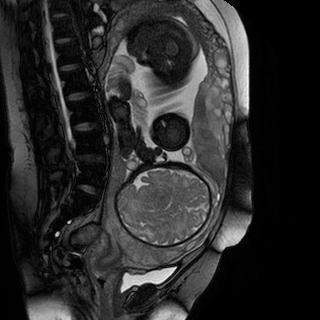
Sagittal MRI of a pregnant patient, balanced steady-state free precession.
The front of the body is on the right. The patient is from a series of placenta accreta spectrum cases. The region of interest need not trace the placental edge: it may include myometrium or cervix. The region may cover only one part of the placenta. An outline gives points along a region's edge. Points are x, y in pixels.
The placenta accreta region of interest takes up about 6% of the picture's area.
{"placenta accreta region of interest": "outline 201,88 193,117 193,138 197,158 204,168 214,174 221,196 205,232 186,245 165,250 143,246 127,235 117,223 112,203 123,174 113,131 113,160 105,197 103,233 87,252 91,266 100,275 110,270 158,267 173,263 194,250 213,228 224,194 225,151 217,106"}